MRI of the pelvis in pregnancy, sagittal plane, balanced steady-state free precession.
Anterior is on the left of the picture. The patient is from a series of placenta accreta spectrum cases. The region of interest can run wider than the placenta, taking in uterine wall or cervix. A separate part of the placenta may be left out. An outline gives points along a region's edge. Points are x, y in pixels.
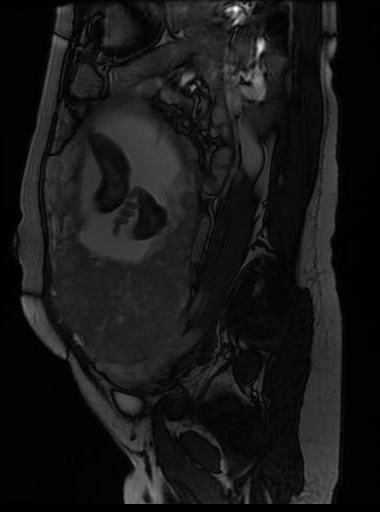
Measurements: The placenta accreta region of interest spans about 35% of the picture's height. It fills about 7% of the picture.
Placenta accreta region of interest: outline 197,193 200,213 179,317 144,360 100,359 70,323 55,277 73,220 84,242 109,260 152,260.